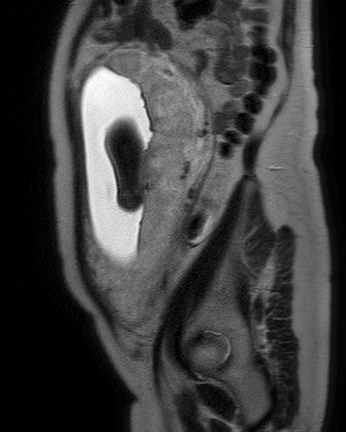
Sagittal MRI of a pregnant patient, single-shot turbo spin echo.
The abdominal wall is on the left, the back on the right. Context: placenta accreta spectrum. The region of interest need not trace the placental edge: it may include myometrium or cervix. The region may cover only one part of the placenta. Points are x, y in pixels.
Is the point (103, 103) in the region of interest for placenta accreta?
No, it is outside.
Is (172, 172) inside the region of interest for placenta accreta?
Yes.
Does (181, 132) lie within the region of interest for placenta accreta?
Yes, it lies within the region.